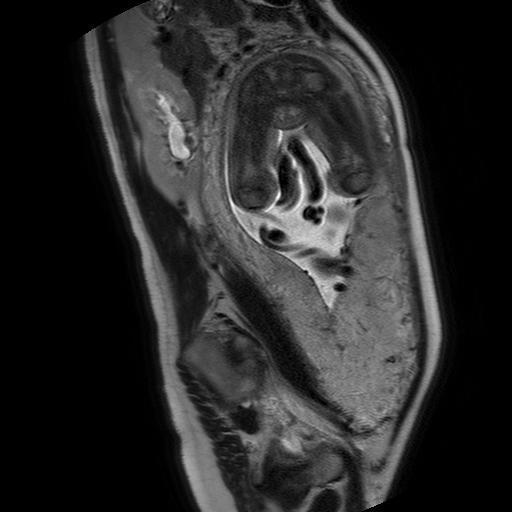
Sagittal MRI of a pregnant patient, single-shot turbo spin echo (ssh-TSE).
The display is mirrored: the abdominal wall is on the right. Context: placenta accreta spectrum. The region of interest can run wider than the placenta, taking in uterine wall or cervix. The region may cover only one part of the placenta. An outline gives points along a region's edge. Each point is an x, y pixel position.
Measurements: From top to bottom the region of interest for placenta accreta covers roughly 45% of the picture.
Region of interest for placenta accreta: outline (383, 193) (366, 193) (357, 211) (334, 311) (323, 309) (307, 272) (244, 234) (324, 392) (361, 431) (379, 428) (398, 411) (418, 360) (403, 232) (396, 206).